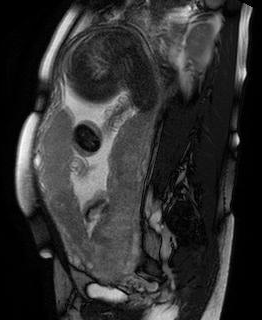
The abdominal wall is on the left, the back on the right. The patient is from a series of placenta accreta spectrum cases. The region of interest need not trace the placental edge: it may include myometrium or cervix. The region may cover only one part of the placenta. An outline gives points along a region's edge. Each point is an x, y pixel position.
Sagittal MRI of the gravid uterus, balanced steady-state free precession.
Position of the region of interest for placenta accreta: outline 158,105 143,185 139,256 134,269 119,284 109,287 67,259 65,244 37,187 33,156 37,132 53,112 66,109 72,127 69,179 84,231 91,238 109,199 109,159 122,125 133,115.
Measurements: The region spans about 55% of the picture's height.